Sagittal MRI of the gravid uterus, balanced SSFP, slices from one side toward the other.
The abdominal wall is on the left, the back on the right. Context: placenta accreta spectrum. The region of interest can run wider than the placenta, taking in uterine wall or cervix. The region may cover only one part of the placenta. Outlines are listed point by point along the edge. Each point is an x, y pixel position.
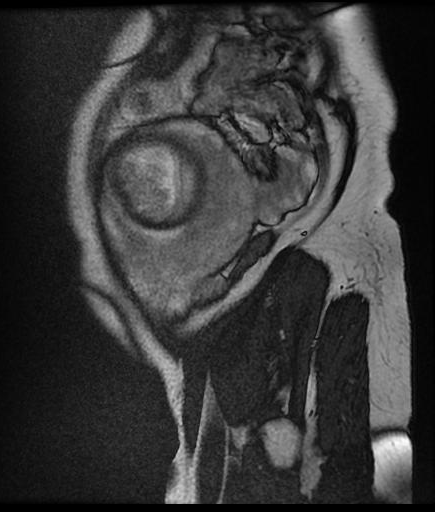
Image 1: placenta accreta region of interest, outline 174,120 212,125 235,150 256,192 246,241 218,272 220,294 168,318 143,306 104,241 98,201 103,188 139,235 155,239 180,235 202,220 208,159 181,139 141,129.
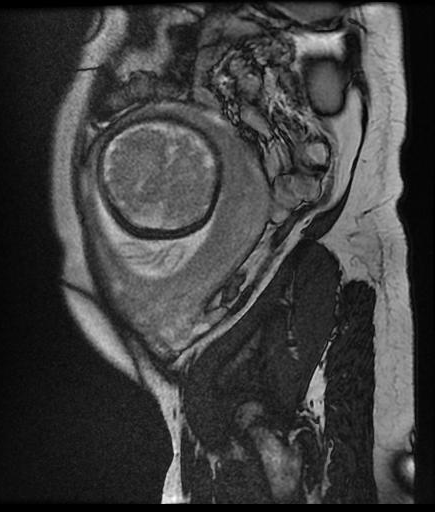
Image 2: region of interest, outline 158,103 203,107 228,121 261,167 267,211 244,261 200,307 211,321 208,329 189,342 178,357 167,361 149,349 116,312 94,243 94,227 125,273 143,280 169,280 196,258 216,226 224,177 221,152 207,129 178,113 122,118 139,107.
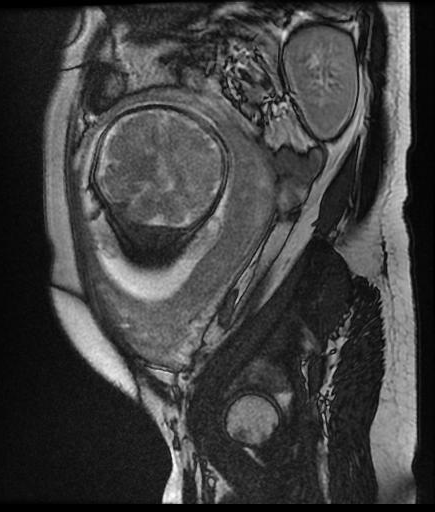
Image 3: region of interest, outline 160,89 211,97 245,119 265,156 274,186 274,212 262,241 226,293 204,333 203,344 192,352 185,368 176,370 139,357 107,324 94,298 87,242 87,237 100,272 119,294 137,302 158,303 179,291 220,237 233,188 233,149 220,124 198,107 177,101 139,100 114,111 113,106 131,94.
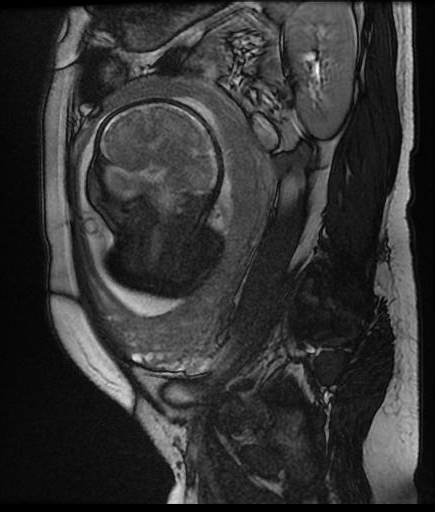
Image 4: region of interest, outline 145,77 206,78 223,87 251,126 275,175 270,220 217,335 215,360 185,374 146,369 123,356 101,324 87,280 86,260 105,295 131,314 151,319 188,302 212,279 226,254 235,218 235,184 223,133 210,105 194,95 157,95 134,99 101,114 106,98.
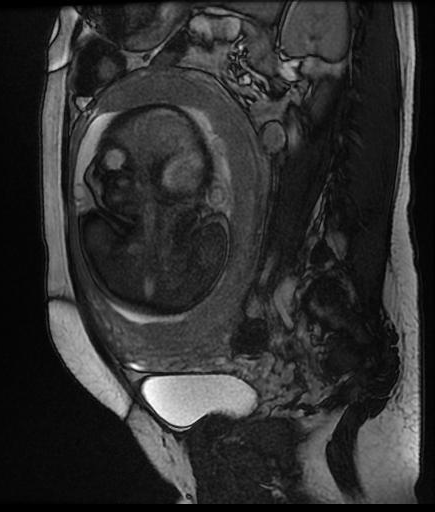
Image 5: region of interest, outline 147,67 207,73 249,119 269,168 258,258 227,356 220,367 194,373 144,371 126,363 120,354 132,331 186,319 221,281 230,254 236,204 226,144 198,105 148,102 94,112 90,102 102,88.
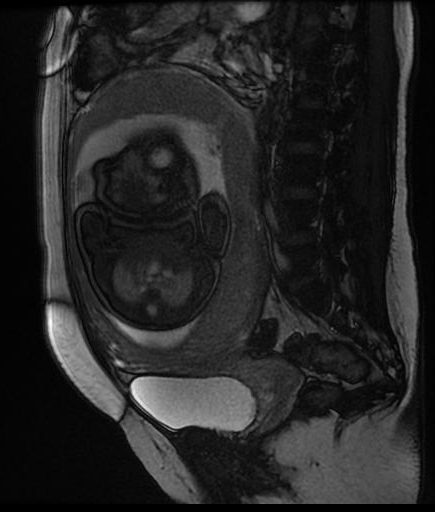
Image 6: region of interest, outline 161,61 215,81 252,111 257,125 268,289 247,348 250,356 288,363 289,381 273,391 250,388 233,375 168,373 174,351 211,303 231,237 222,153 207,124 181,113 113,120 81,145 66,183 69,132 84,102 111,74.
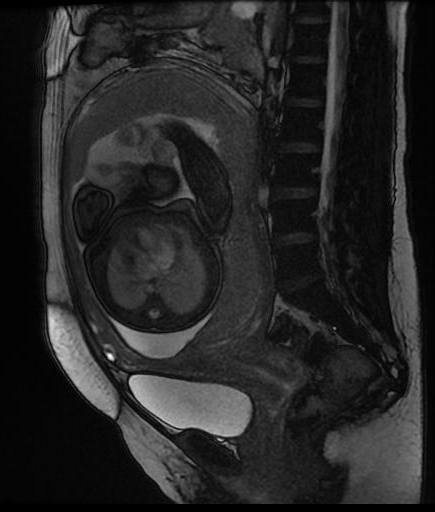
Image 7: region of interest, outline 165,57 204,69 256,110 261,176 254,192 276,287 266,336 302,366 292,397 279,411 254,393 172,370 221,304 233,206 216,124 196,116 131,121 90,142 78,177 61,183 69,120 82,101 124,69.
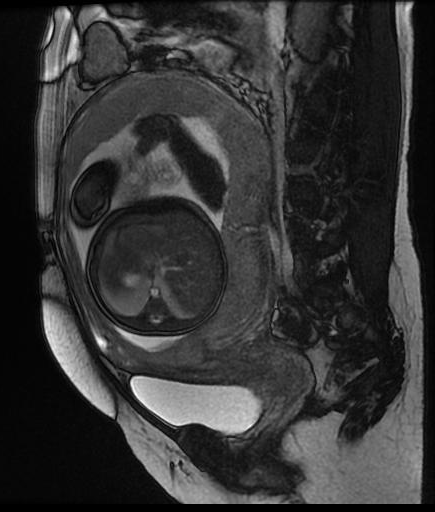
Image 8: region of interest, outline 149,68 204,75 240,100 264,128 274,175 264,223 270,255 264,337 308,359 315,383 299,402 271,407 246,386 133,372 106,357 88,331 92,305 111,329 138,350 168,351 207,327 220,310 226,291 228,251 223,224 230,158 208,119 167,110 134,117 87,153 65,193 55,199 62,141 80,108 103,86.
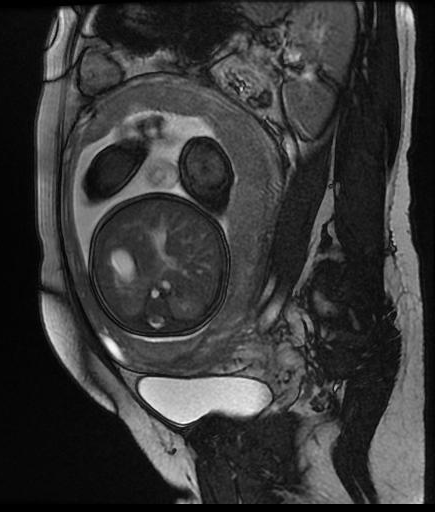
Image 9: region of interest, outline 162,72 200,81 239,104 267,132 283,166 279,216 256,307 240,343 208,375 134,368 116,330 141,342 184,342 199,335 225,303 232,272 230,219 241,181 229,151 205,115 154,108 127,112 80,146 83,121 102,97 133,76.
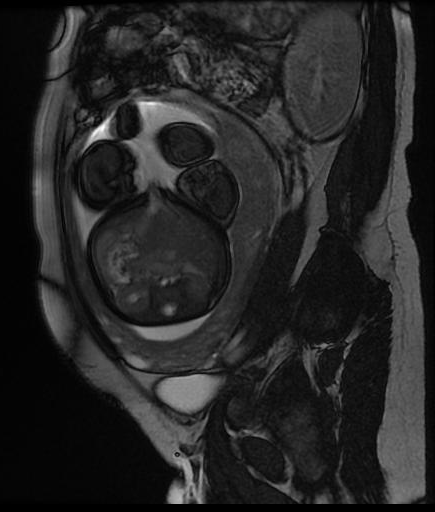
Image 10: region of interest, outline 220,109 243,118 276,160 280,185 278,220 249,299 212,365 180,373 158,374 122,358 94,319 64,236 64,210 69,194 89,275 103,307 119,323 141,339 151,341 174,342 191,335 220,307 235,270 232,236 241,216 243,191 242,181 221,156 214,129 214,116.
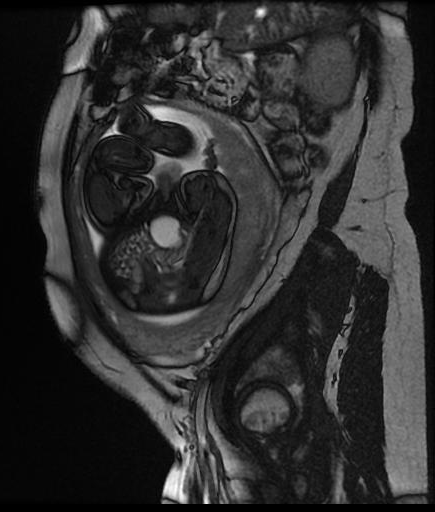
Image 11: region of interest, outline 218,112 251,133 278,182 282,198 273,236 237,313 204,355 174,367 148,362 116,342 109,318 118,312 134,322 177,326 198,317 220,292 233,257 241,206 210,125 210,114.
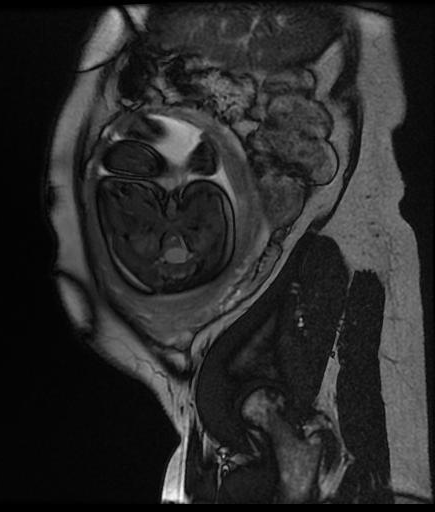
Image 12: region of interest, outline 179,108 220,122 234,131 244,149 266,213 265,247 251,279 191,337 186,346 159,343 107,291 94,261 85,220 85,188 89,177 93,188 93,220 113,269 126,288 144,296 181,298 204,292 231,268 239,228 238,200 214,137.